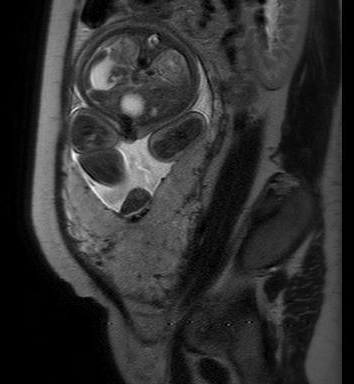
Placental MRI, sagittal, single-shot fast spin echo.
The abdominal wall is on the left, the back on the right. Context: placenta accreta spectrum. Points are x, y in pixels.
Position of the maternal bowel: (188, 31).
Position of the fetal trunk: (169, 67).
Position of the fetal limb: (85, 126).
Position of the paraspinal muscle: (303, 146).
Position of the iliopsoas muscle: (236, 176) and (211, 250).
Position of the hip bone: (297, 213).
Position of the placenta: (101, 222).
Position of the gluteal muscle: (303, 296).